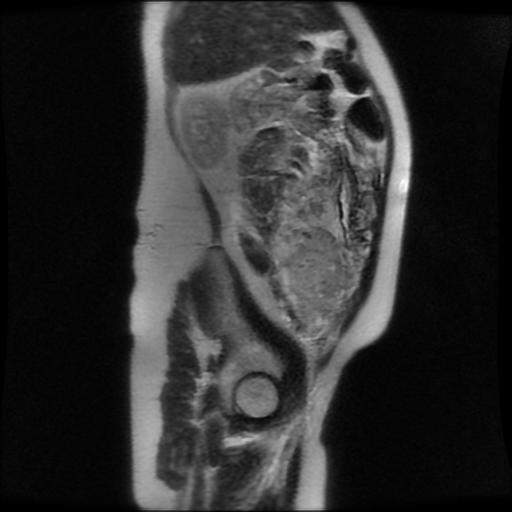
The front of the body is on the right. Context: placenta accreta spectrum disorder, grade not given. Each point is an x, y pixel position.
Sagittal MRI of a pregnant patient, single-shot TSE.
Maternal liver: (225, 48).
Maternal bowel: (265, 148).
Subcutaneous fat: (188, 227).
Placenta: (303, 267).
Gluteal muscle: (199, 290) and (184, 365).
Iliopsoas muscle: (267, 332).